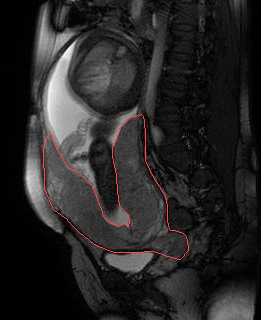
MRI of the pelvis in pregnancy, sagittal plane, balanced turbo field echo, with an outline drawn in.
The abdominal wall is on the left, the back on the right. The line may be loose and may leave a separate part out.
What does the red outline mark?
The placenta accreta region of interest. From top to bottom the region covers roughly 45% of the picture.